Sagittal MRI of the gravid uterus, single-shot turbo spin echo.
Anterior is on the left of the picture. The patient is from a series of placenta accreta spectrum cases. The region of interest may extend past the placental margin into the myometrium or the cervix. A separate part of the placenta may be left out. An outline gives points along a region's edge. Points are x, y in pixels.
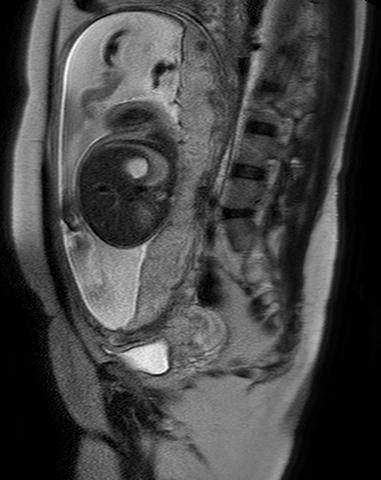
Position of the region of interest for placenta accreta: outline 191,18 208,33 221,60 226,102 221,152 206,187 191,270 194,302 211,310 226,329 213,348 192,354 159,331 127,328 137,318 149,243 171,220.
The region spans about 70% of the picture's height.